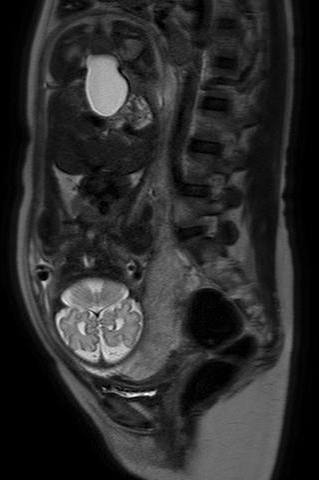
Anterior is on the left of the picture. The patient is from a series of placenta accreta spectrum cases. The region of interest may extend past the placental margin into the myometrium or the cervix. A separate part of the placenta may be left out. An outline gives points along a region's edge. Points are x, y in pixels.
Sagittal MRI of a pregnant patient, single-shot TSE.
At its thickest the placenta accreta region of interest measures about 15% of its long extent.
{"placenta accreta region of interest": "outline (168, 63) (176, 70) (166, 184) (168, 230) (195, 269) (196, 279) (196, 288) (183, 300) (178, 340) (203, 352) (168, 380) (133, 382) (119, 377) (139, 350) (147, 324) (146, 283) (156, 262) (154, 165) (161, 147)"}